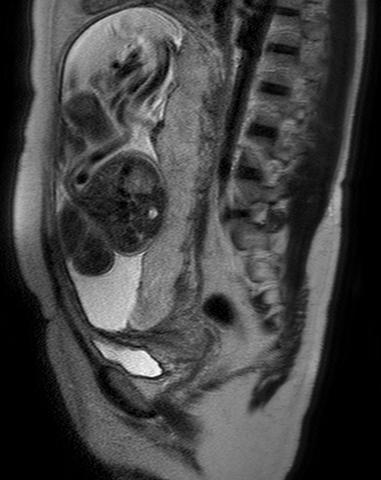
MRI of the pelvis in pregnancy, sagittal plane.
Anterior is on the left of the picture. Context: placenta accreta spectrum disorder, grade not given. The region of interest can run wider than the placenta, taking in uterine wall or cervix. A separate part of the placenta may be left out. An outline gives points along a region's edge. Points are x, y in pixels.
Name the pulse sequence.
Single-shot turbo spin echo.
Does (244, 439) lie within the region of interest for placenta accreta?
No, it lies outside the region.
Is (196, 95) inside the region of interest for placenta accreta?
Yes, it is inside.
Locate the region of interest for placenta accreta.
Region of interest for placenta accreta: outline 192,22 213,37 227,55 219,91 217,141 195,241 197,284 192,307 204,319 214,342 208,357 192,363 160,352 129,330 140,301 145,255 170,223 173,186 158,153 157,130 177,81.